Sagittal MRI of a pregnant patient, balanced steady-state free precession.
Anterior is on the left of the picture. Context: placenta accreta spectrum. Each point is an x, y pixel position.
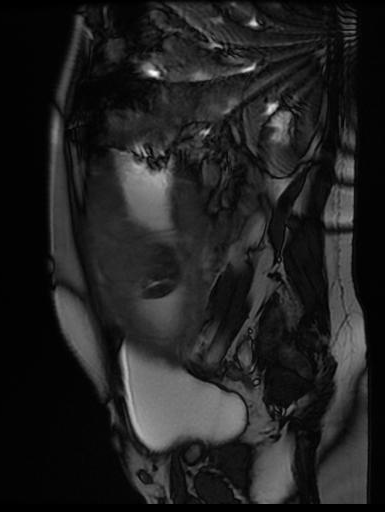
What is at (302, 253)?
Iliopsoas muscle.
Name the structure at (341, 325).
Subcutaneous fat.
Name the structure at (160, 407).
Maternal bladder.
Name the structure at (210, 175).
Maternal bowel.
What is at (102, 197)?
Placenta.